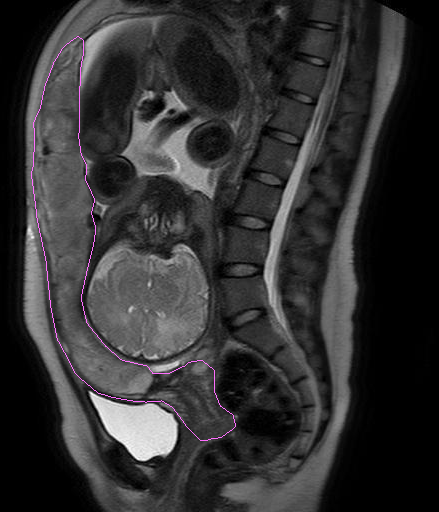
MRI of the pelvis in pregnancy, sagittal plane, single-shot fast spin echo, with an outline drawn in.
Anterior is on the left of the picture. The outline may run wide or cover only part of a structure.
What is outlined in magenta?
The placental region of interest. It spans about 80% of the picture's height. It fills about 8% of the picture.